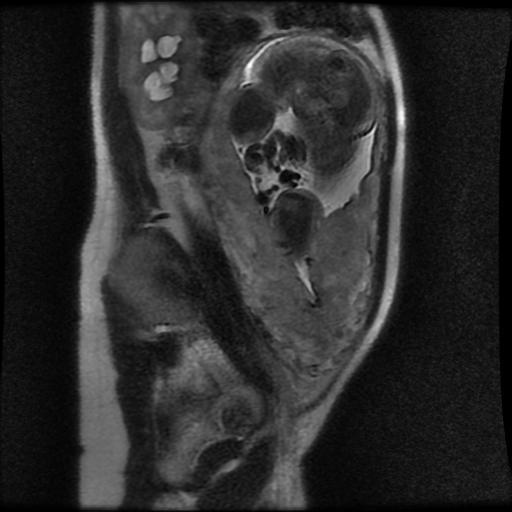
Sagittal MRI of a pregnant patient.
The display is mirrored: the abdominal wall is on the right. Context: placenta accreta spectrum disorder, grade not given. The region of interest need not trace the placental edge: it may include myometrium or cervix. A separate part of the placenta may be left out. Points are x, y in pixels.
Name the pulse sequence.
Single-shot fast spin echo.
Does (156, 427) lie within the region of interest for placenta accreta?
No, it is outside.
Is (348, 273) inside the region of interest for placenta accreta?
Yes.